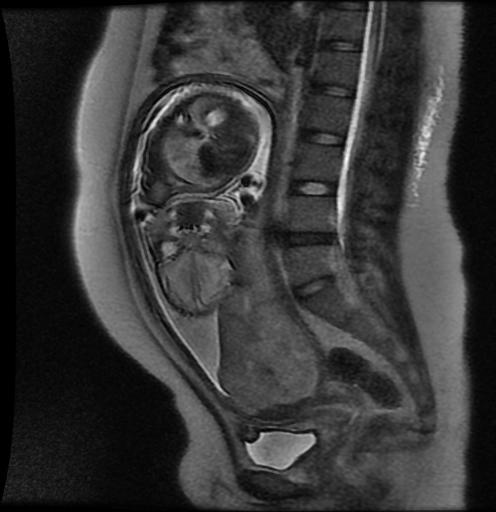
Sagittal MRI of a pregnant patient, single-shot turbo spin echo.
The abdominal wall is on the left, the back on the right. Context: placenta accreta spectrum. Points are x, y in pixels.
Maternal bowel: (243, 65).
Fetal trunk: (226, 162).
Subcutaneous fat: (89, 222) and (425, 245).
Fetal brain: (191, 262).